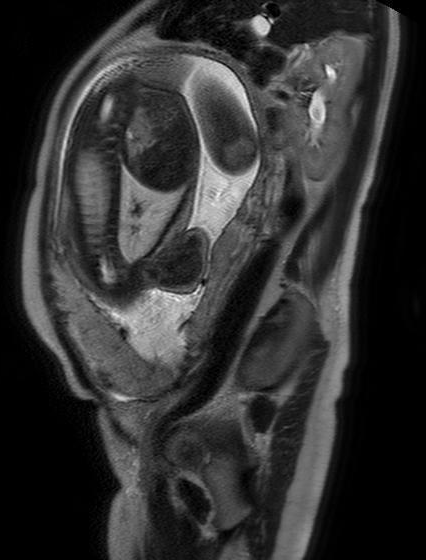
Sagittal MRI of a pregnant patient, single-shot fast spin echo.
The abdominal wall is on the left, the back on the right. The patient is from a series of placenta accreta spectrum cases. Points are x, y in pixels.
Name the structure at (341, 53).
Maternal kidney.
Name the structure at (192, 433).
Femoral head.
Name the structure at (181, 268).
Fetal limb.
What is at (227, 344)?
Iliopsoas muscle.
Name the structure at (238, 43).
Maternal bowel.